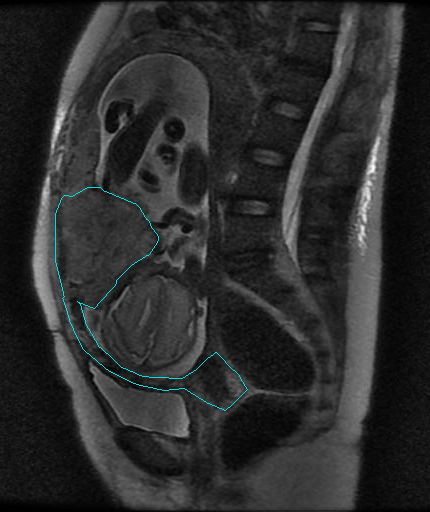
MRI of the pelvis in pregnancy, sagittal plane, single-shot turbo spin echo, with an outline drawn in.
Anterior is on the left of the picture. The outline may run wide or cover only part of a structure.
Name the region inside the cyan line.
The placenta accreta region of interest. At its thickest the region measures about 30% of its long extent.